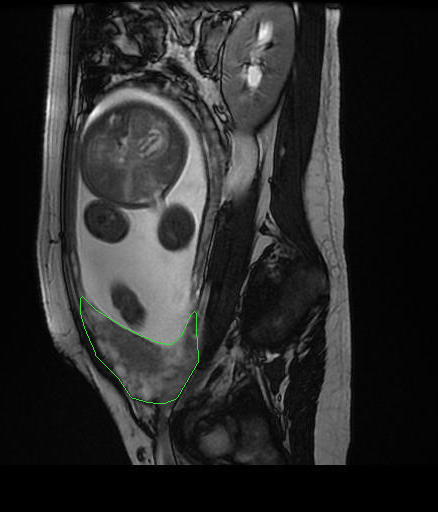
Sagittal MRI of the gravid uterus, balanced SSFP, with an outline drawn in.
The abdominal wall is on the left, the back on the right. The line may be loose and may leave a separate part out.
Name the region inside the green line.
The placenta accreta region of interest. It is at most about 40% as thick as it is long. It fills about 3% of the picture.